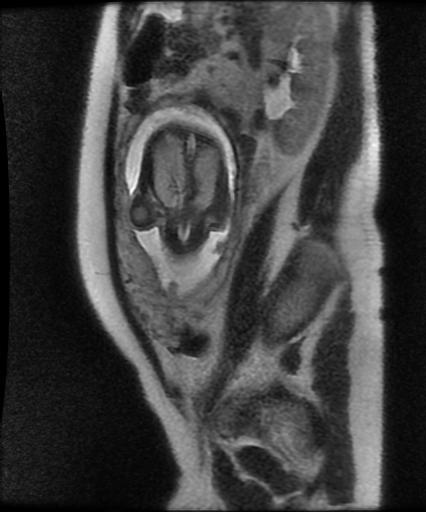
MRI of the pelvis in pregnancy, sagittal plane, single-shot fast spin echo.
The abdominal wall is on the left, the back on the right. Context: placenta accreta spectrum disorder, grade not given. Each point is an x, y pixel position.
Position of the maternal kidney: (302, 120).
Position of the paraspinal muscle: (334, 154).
Position of the iliopsoas muscle: (288, 169).
Position of the placenta: (169, 306).
Position of the gluteal muscle: (327, 431).
Position of the femoral head: (257, 461).